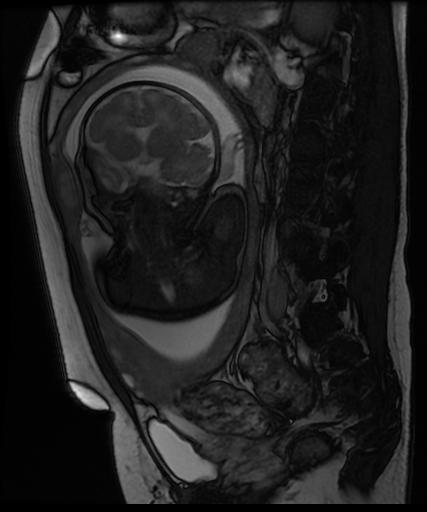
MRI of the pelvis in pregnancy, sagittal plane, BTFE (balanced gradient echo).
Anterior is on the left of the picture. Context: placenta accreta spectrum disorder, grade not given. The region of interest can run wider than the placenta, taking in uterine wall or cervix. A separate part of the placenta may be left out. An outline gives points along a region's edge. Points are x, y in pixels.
- The placental region of interest spans about 50% of the picture's height.
Position of the placental region of interest: outline 55,149 61,151 66,159 78,191 80,211 75,224 87,279 98,306 116,327 130,334 150,351 174,362 204,357 216,344 236,305 248,241 249,189 255,190 259,252 248,302 248,318 219,367 207,376 190,383 172,401 156,404 133,393 108,358 85,297 76,258 56,202 48,153.